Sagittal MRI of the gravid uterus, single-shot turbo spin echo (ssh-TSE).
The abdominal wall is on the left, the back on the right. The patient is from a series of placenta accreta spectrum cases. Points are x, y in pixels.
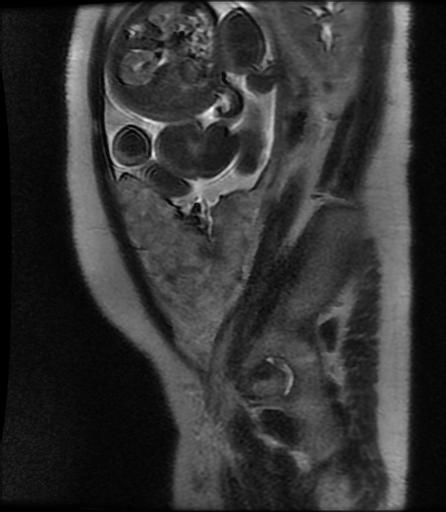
Maternal bowel: (286, 31).
Fetal trunk: (167, 100).
Subcutaneous fat: (384, 215) and (107, 272).
Placenta: (207, 250) and (212, 311).
Hip or thigh muscle: (244, 440).
Gluteal muscle: (319, 444).